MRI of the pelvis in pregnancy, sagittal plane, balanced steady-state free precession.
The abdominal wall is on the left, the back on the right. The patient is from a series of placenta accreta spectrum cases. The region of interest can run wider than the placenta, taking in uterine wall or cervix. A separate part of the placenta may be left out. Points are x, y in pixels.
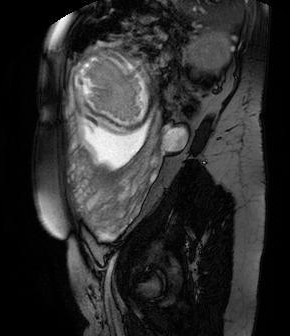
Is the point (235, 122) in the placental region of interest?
No, it is outside.
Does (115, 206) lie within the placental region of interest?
Yes, it lies within the region.